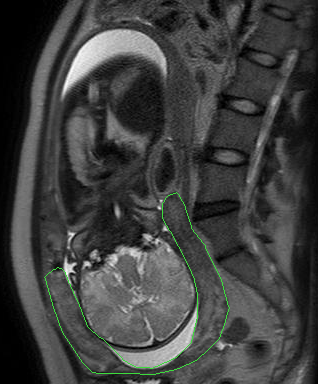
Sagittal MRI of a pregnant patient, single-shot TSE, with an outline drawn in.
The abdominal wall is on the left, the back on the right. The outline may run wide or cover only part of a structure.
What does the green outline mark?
The region of interest for placenta accreta. It fills about 6% of the picture.